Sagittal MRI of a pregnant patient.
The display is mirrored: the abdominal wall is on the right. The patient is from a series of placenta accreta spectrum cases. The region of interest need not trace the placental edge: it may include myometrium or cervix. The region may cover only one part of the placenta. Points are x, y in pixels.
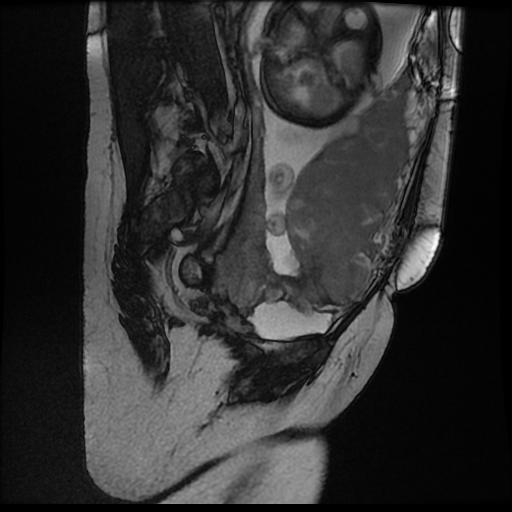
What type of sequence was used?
Balanced steady-state free precession.
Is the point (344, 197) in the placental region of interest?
Yes.
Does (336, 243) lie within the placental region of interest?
Yes.
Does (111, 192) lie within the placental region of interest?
No, it is outside.